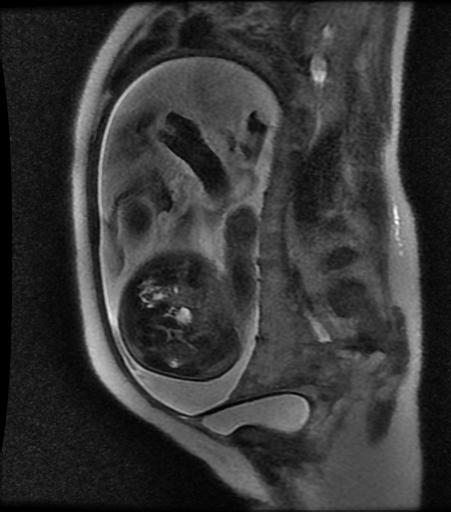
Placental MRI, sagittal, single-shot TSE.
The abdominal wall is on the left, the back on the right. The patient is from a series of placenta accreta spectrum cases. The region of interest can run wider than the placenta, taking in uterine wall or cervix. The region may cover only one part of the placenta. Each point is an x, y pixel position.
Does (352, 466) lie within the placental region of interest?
No, it is outside.
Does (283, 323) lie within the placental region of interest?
Yes, it is inside.
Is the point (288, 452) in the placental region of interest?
No.